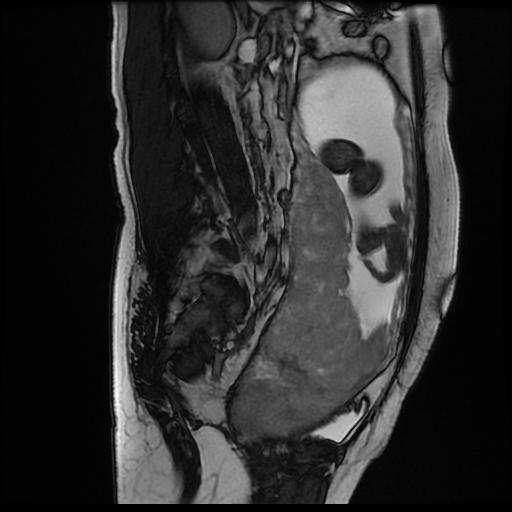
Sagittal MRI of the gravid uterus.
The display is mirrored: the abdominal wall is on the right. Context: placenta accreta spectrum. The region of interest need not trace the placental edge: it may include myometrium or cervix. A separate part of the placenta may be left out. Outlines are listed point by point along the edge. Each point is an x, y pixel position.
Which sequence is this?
Balanced turbo field echo.
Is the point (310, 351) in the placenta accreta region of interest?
Yes, it is inside.
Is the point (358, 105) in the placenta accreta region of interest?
No.
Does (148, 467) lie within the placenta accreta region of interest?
No.
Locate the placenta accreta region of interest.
Placenta accreta region of interest: outline 317,162 296,201 285,297 254,364 229,395 232,422 243,432 285,435 322,422 386,363 386,326 360,342 355,312 337,292 346,284 349,220 331,175.